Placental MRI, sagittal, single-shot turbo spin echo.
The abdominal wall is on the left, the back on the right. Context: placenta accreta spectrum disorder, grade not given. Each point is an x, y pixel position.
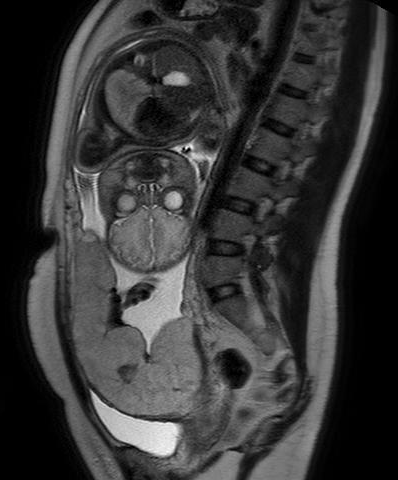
Fetal trunk: (124, 91).
Maternal vertebral body: (229, 225).
Placenta: (86, 296) and (125, 372).
Maternal bladder: (162, 442).